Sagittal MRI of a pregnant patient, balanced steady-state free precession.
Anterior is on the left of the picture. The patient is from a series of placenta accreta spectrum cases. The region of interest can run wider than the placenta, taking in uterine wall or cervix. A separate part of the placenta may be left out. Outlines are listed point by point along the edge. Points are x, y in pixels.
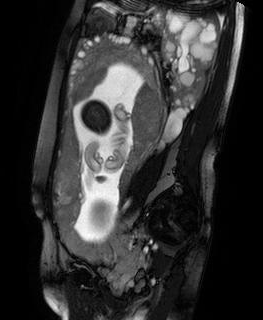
Region of interest for placenta accreta: outline 81,45 87,46 106,67 103,76 89,94 72,104 71,118 77,142 80,175 80,202 78,212 71,222 81,241 90,244 107,240 121,222 129,253 126,260 114,265 98,264 73,253 63,244 57,225 53,198 56,160 72,59.
- The region takes up about 6% of the picture's area.